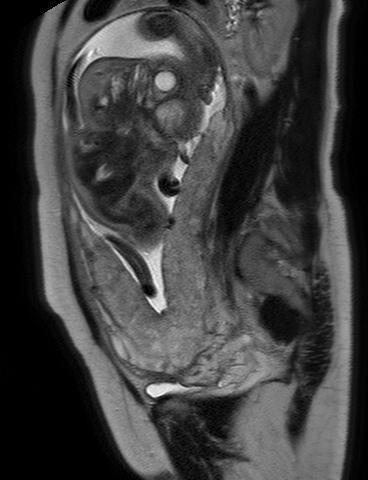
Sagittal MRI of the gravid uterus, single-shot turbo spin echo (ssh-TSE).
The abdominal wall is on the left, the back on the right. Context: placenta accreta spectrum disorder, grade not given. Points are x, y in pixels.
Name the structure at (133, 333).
Placenta.
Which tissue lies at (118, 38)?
Amniotic fluid.
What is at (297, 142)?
Paraspinal muscle.
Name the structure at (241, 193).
Iliopsoas muscle.